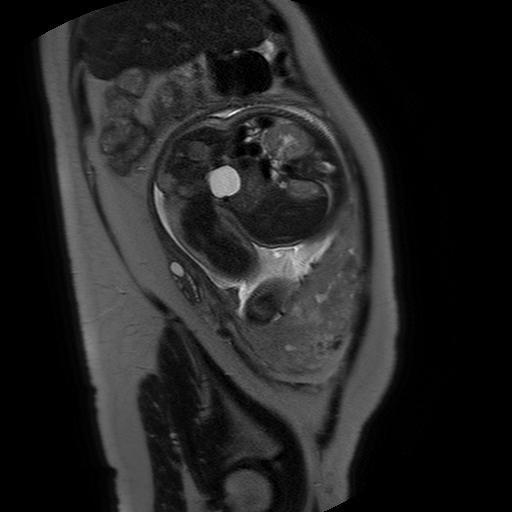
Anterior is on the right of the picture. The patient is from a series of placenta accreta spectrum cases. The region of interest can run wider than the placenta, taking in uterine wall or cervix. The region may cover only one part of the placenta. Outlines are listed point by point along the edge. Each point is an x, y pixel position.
MRI of the pelvis in pregnancy, sagittal plane, single-shot turbo spin echo.
Measurements: The placental region of interest is at most about 40% as thick as it is long.
Placental region of interest: outline 352,198 291,311 270,324 236,315 234,332 246,360 275,380 319,385 344,362 360,315 364,271 364,222.